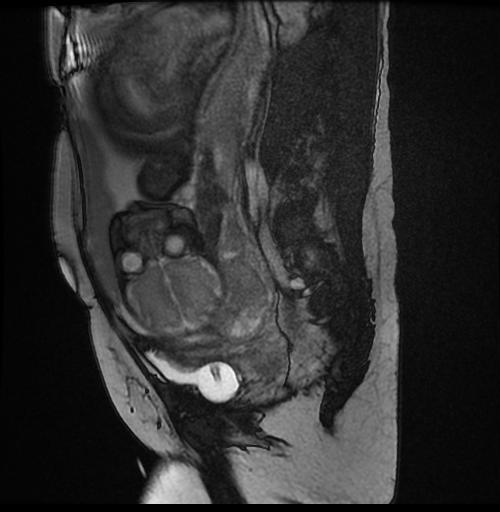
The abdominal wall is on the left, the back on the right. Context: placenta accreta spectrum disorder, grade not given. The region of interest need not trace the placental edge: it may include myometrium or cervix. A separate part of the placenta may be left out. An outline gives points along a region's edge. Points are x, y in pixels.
Placental MRI, sagittal, balanced turbo field echo.
{"placental region of interest": "outline (254, 9) (264, 13) (270, 47) (267, 75) (241, 170) (248, 220) (276, 292) (276, 320) (287, 339) (287, 369) (279, 380) (241, 373) (217, 358) (215, 330) (228, 294) (199, 211) (199, 164) (207, 109)"}
The region spans about 70% of the picture's height.